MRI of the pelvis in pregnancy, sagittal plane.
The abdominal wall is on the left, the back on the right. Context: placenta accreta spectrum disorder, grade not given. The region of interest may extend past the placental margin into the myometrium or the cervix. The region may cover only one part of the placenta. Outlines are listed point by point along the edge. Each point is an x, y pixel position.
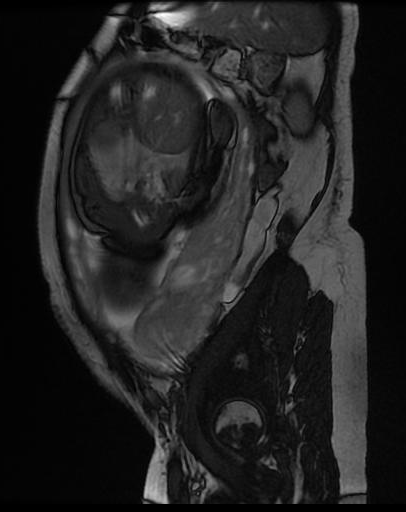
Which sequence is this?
BTFE (balanced gradient echo).
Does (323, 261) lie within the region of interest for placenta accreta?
No, it is outside.
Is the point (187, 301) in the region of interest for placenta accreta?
Yes.
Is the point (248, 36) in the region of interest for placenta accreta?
No.
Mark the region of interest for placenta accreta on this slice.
Region of interest for placenta accreta: outline 251,148 247,218 237,254 220,280 209,324 186,352 164,363 141,356 118,332 134,329 139,311 158,291 165,269 185,247 193,229 220,212 226,189.